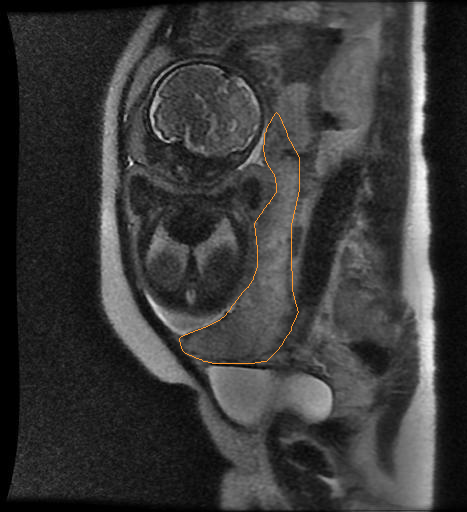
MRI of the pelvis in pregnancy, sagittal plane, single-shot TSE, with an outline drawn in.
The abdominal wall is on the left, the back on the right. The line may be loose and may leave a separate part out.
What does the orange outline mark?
The placental region of interest. It takes up about 4% of the picture's area. It is at most about 25% as thick as it is long.